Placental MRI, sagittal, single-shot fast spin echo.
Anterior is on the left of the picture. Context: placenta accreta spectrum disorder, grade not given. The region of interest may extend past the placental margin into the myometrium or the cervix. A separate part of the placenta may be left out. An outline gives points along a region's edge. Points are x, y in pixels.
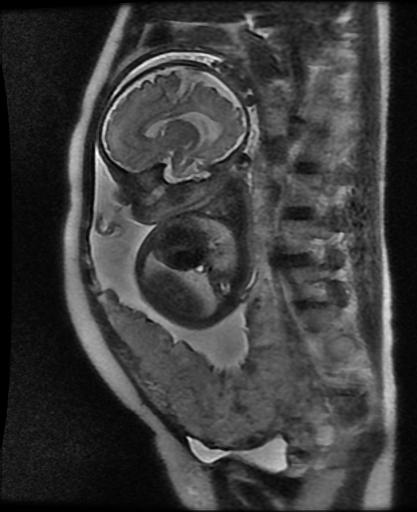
Measurements: The placenta accreta region of interest fills about 10% of the picture.
Placenta accreta region of interest: outline (261, 155) (271, 265) (290, 334) (325, 405) (325, 439) (310, 450) (280, 433) (250, 450) (221, 450) (177, 427) (97, 312) (96, 291) (105, 290) (111, 303) (131, 309) (172, 347) (189, 347) (224, 374) (239, 372) (251, 352) (247, 309) (258, 275) (254, 172).